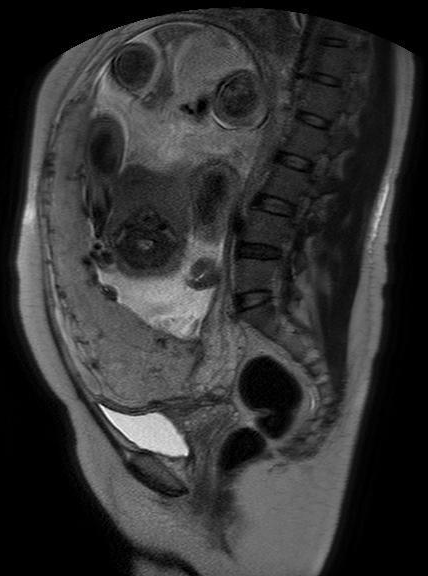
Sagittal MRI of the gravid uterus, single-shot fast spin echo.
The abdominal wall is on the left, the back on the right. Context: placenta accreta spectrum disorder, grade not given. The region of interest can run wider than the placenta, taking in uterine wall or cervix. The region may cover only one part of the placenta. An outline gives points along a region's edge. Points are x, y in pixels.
- The region of interest for placenta accreta spans about 55% of the picture's height.
Region of interest for placenta accreta: outline 72,93 88,102 78,185 90,276 135,320 164,337 193,341 206,333 212,301 226,284 247,343 225,396 134,411 107,406 82,382 51,299 38,209 54,116.